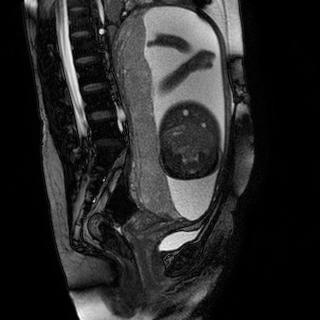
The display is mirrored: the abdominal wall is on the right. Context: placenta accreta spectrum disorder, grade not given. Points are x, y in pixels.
Placental MRI, sagittal, balanced turbo field echo.
Position of the amniotic fluid: (170, 26), (169, 59) and (201, 86).
Position of the maternal vertebral body: (87, 46).
Position of the placenta: (144, 146).
Position of the cervix: (152, 225).